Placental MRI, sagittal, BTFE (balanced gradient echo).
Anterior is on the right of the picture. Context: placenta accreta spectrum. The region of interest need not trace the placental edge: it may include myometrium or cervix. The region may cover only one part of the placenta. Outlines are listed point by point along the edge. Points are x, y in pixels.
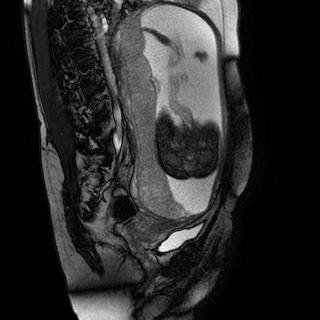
Placenta accreta region of interest: outline (138, 11) (123, 17) (112, 33) (114, 78) (133, 151) (130, 192) (137, 208) (134, 217) (115, 227) (130, 247) (151, 247) (195, 217) (185, 214) (172, 199) (154, 155) (155, 89) (142, 55).
The region fills about 8% of the picture.